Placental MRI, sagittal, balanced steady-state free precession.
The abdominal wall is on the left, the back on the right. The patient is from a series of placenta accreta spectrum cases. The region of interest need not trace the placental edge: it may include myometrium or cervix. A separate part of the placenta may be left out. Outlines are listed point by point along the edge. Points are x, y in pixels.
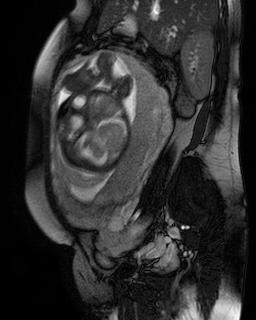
Position of the region of interest for placenta accreta: outline 127,52 140,59 163,86 174,125 136,203 136,209 149,216 145,235 134,251 112,257 96,245 96,233 64,218 53,198 49,165 52,155 68,191 81,203 92,203 106,185 131,143 137,115 137,80 124,62.
From top to bottom the region covers roughly 65% of the picture. It takes up about 11% of the picture's area.